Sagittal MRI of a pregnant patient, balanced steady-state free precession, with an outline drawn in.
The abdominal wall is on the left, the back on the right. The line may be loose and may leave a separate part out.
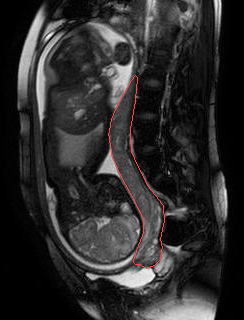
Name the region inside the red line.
The region of interest for placenta accreta. It fills about 4% of the picture.